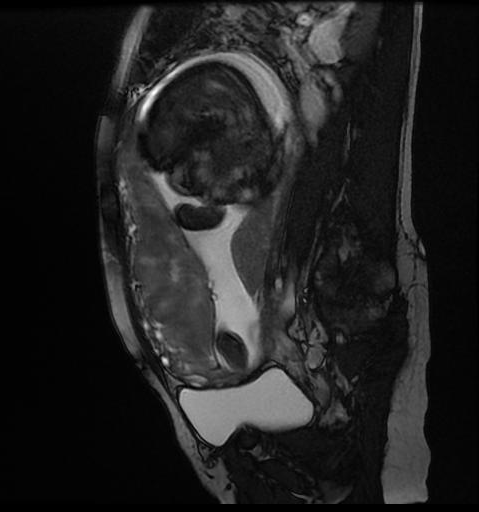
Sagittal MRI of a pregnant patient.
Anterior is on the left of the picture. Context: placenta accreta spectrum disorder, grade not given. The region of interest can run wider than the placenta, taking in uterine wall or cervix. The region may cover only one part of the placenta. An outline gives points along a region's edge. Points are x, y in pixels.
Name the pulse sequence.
Balanced steady-state free precession.
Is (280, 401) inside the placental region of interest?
No, it is outside.
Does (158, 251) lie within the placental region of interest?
Yes, it lies within the region.
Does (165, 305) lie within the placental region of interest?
Yes, it is inside.
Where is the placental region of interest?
Placental region of interest: outline 134,106 131,128 140,158 208,285 215,356 232,375 253,372 230,385 187,386 166,371 135,302 118,192 122,127.